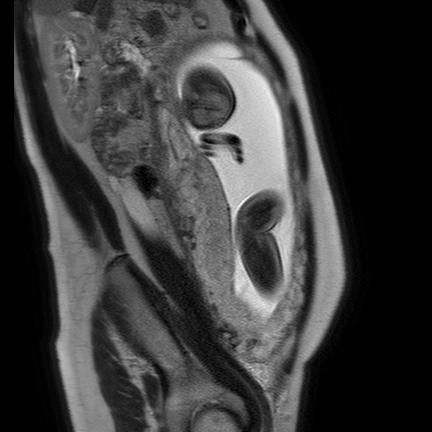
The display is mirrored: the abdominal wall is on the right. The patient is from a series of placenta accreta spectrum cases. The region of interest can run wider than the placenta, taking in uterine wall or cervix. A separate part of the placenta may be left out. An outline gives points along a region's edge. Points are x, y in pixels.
Placental MRI, sagittal, single-shot turbo spin echo.
Position of the placenta accreta region of interest: outline 179,141 164,145 159,151 208,310 226,346 238,359 251,362 267,359 293,322 292,300 280,308 270,325 263,325 232,295 231,239 225,197 208,160 193,144.
The region fills about 6% of the picture.